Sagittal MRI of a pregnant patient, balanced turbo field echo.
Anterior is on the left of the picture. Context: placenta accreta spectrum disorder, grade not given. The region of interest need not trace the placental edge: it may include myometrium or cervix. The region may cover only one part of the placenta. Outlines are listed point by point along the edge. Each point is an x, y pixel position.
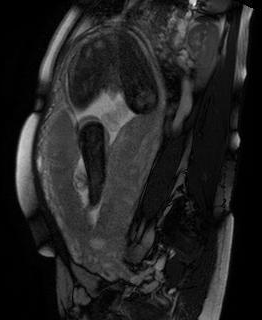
The placental region of interest takes up about 13% of the picture's area.
{"placental region of interest": "outline 59,111 64,111 70,122 78,156 72,172 73,189 81,198 92,228 100,216 110,151 126,121 164,111 156,154 127,231 121,265 103,273 75,262 41,184 36,145"}